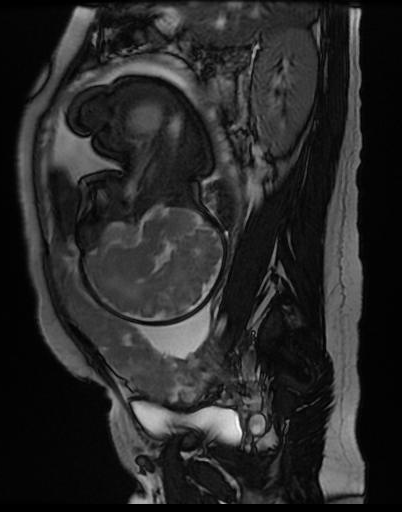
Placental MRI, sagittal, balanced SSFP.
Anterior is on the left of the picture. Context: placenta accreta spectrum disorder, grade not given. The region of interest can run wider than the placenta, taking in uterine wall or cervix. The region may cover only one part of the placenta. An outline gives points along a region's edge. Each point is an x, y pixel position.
Placenta accreta region of interest: outline 52,235 66,251 81,292 122,324 136,327 157,353 194,358 207,340 215,339 220,368 205,405 187,409 149,399 132,390 112,369 65,308 50,261.
The region spans about 35% of the picture's height.